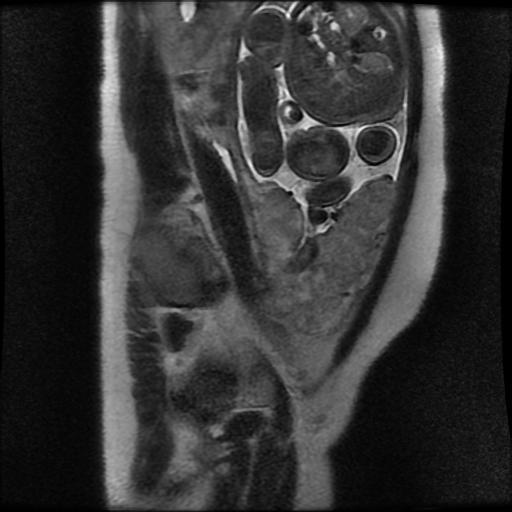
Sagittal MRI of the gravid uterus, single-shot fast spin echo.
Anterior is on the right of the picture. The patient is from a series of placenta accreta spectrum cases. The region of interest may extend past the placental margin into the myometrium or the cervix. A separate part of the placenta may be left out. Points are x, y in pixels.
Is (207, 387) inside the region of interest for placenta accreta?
No, it lies outside the region.
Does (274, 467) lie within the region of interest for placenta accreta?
No, it is outside.
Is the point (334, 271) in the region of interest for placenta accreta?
Yes, it is inside.